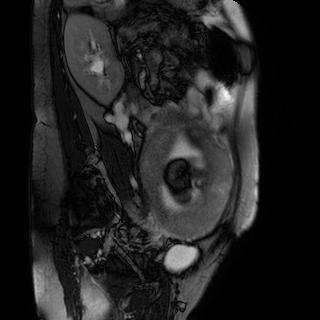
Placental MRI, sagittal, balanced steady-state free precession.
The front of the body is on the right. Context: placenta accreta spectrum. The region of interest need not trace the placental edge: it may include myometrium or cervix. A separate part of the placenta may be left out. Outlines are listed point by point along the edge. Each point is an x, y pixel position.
From top to bottom the placenta accreta region of interest covers roughly 35% of the picture.
Position of the placenta accreta region of interest: outline (172, 127) (157, 127) (147, 133) (142, 157) (142, 178) (152, 208) (164, 231) (193, 240) (211, 229) (219, 219) (228, 200) (232, 163) (226, 151) (219, 146) (212, 145) (207, 148) (205, 154) (211, 187) (206, 200) (183, 212) (171, 211) (160, 197) (160, 182) (166, 153) (175, 136).